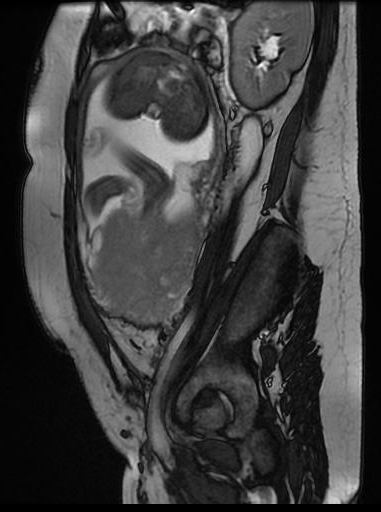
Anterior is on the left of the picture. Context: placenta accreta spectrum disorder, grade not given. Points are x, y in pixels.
Sagittal MRI of a pregnant patient, balanced turbo field echo.
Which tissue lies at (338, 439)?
Subcutaneous fat.
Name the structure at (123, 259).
Placenta.
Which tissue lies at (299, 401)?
Gluteal muscle.
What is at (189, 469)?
Hip or thigh muscle.
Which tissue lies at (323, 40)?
Paraspinal muscle.